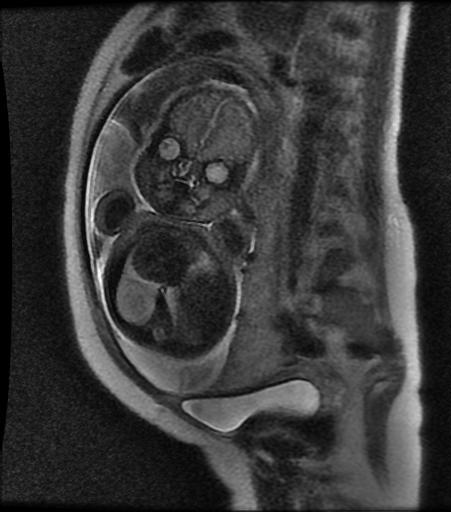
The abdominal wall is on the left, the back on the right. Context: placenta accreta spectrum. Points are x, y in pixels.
MRI of the pelvis in pregnancy, sagittal plane, single-shot turbo spin echo (ssh-TSE).
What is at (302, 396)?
Maternal bladder.
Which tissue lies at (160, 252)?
Fetal trunk.
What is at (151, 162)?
Fetal face or neck.
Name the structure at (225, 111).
Fetal brain.
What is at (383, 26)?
Paraspinal muscle.